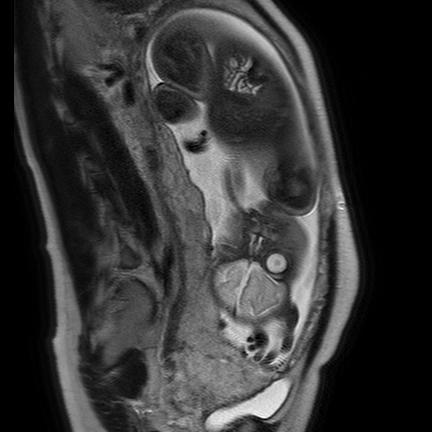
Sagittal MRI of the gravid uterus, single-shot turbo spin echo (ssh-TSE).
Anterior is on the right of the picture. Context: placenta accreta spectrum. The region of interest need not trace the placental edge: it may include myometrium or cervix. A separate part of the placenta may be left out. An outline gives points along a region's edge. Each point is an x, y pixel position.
Position of the region of interest for placenta accreta: outline (163, 124) (157, 125) (161, 150) (159, 198) (178, 235) (182, 260) (181, 295) (169, 344) (166, 403) (175, 412) (193, 415) (232, 406) (254, 395) (277, 379) (280, 371) (251, 363) (218, 335) (219, 310) (207, 290) (210, 229) (203, 218) (201, 191) (187, 180) (178, 149).
Measurements: The region takes up about 7% of the picture's area.